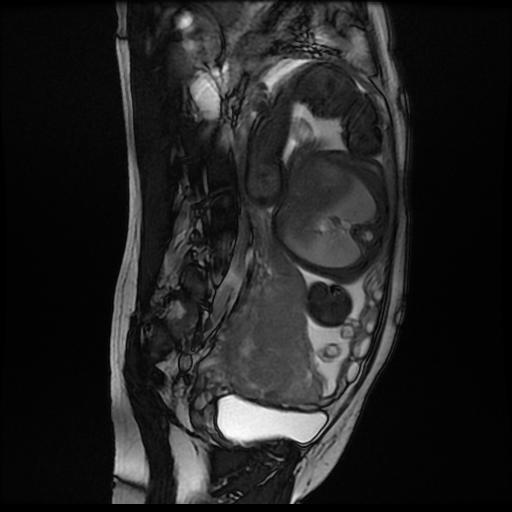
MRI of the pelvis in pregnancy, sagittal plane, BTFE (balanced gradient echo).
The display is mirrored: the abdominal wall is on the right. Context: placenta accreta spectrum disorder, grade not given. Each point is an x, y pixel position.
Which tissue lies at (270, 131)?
Fetal limb.
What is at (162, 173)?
Paraspinal muscle.
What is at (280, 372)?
Placenta.
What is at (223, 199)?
Iliopsoas muscle.
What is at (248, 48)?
Maternal bowel.